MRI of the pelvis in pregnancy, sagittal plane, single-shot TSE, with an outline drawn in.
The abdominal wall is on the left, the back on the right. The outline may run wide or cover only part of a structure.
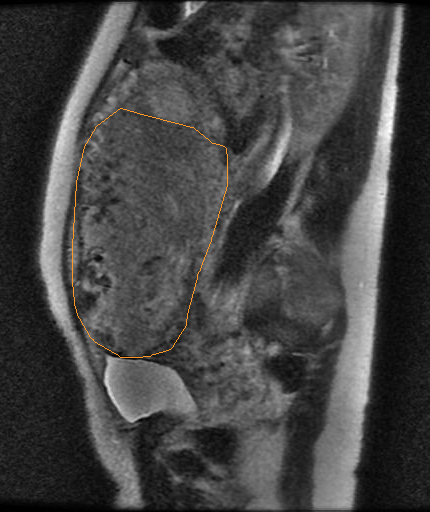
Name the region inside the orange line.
The placental region of interest. At its thickest the region measures about 60% of its long extent.